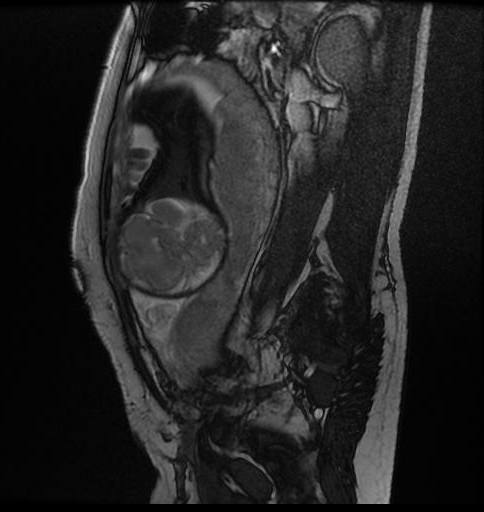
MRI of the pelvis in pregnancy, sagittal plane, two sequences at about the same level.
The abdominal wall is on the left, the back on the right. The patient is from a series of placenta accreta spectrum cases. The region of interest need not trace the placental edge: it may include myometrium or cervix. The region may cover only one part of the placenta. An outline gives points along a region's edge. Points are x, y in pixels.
Image 1, balanced steady-state free precession: placenta accreta region of interest, outline 229,95 251,95 271,118 280,147 279,178 268,220 220,342 220,358 202,367 197,380 186,385 169,375 153,339 175,339 177,314 222,273 227,258 230,227 219,197 216,117.
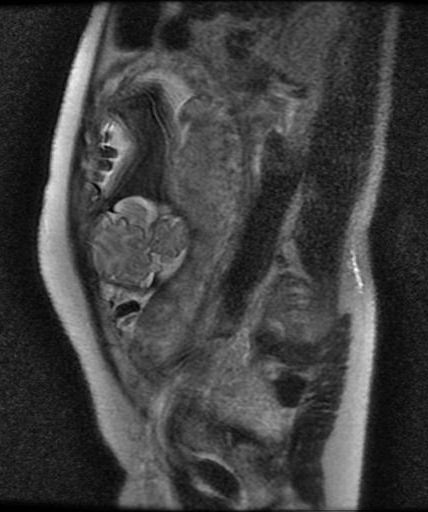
Image 2, single-shot TSE: region of interest, outline 196,95 225,98 238,127 246,167 239,232 223,287 176,375 127,395 114,346 136,333 143,307 191,257 195,224 179,203 178,168 192,123 182,109.